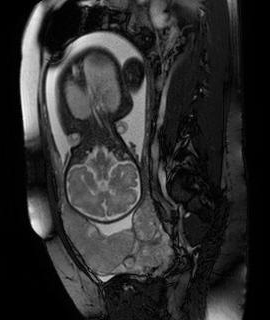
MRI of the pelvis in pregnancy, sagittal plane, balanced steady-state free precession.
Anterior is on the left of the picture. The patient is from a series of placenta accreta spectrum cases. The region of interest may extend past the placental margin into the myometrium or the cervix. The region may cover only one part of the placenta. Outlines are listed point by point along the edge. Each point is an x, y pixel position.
Region of interest for placenta accreta: outline 55,155 61,163 65,198 72,210 106,236 132,227 133,214 146,188 168,241 169,256 161,267 108,274 88,269 63,225.
Measurements: The region fills about 6% of the picture. From top to bottom the region covers roughly 35% of the picture.